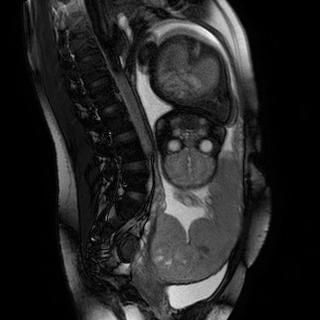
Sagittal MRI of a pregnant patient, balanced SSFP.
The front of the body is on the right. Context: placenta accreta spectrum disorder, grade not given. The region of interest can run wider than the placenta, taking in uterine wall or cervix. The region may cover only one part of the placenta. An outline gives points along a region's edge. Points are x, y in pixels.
The placental region of interest spans about 40% of the picture's height.
{"placental region of interest": "outline (228, 153) (220, 159) (216, 182) (210, 188) (217, 201) (213, 217) (193, 220) (190, 243) (185, 244) (175, 218) (153, 210) (132, 269) (134, 280) (145, 288) (200, 280) (215, 272) (228, 256) (242, 211) (240, 156)"}